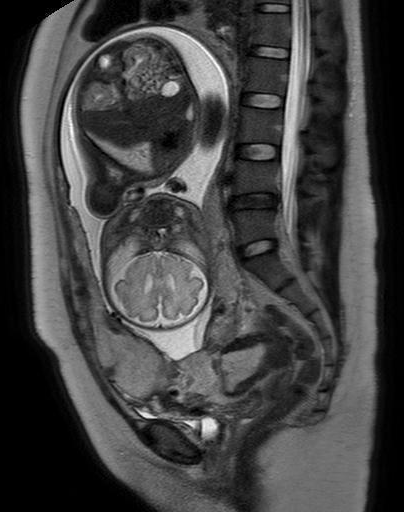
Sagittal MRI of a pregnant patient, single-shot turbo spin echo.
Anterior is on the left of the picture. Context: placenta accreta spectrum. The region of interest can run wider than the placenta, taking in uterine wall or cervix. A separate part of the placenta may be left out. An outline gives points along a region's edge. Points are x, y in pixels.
Measurements: The placenta accreta region of interest spans about 50% of the picture's height.
Position of the placenta accreta region of interest: outline 221,168 235,259 290,353 288,383 265,409 247,417 163,417 129,404 99,366 76,281 68,211 81,226 105,310 170,360 180,359 206,345 214,258 205,198.